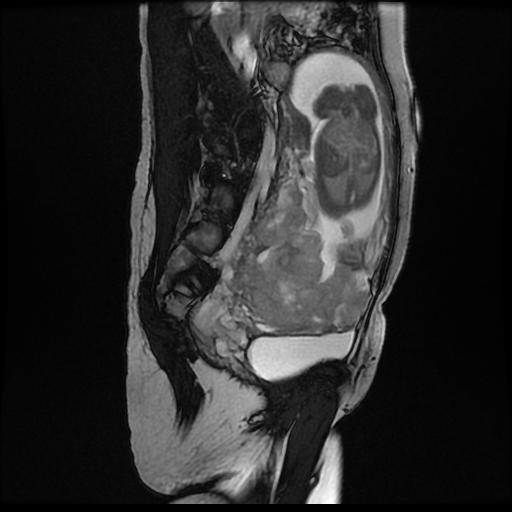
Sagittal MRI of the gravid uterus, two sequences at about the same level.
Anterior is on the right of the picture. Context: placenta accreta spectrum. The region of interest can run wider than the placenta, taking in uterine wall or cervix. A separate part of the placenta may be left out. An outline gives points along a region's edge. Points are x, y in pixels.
Image 1, balanced SSFP: placental region of interest, outline 287,145 248,235 188,317 194,343 212,358 245,354 266,336 349,329 369,300 383,229 341,245 335,270 321,281 318,238 307,228 319,210 313,160 305,149.
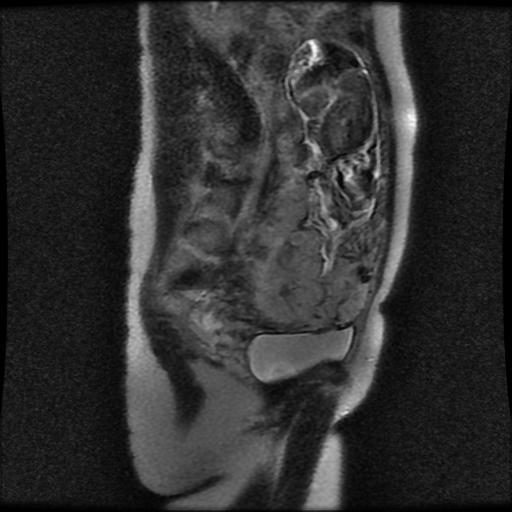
Image 2, single-shot TSE: region of interest, outline 275,138 270,176 229,266 195,304 193,326 227,347 260,331 347,323 364,306 375,276 377,221 348,239 340,260 322,269 322,230 299,225 308,213 306,179.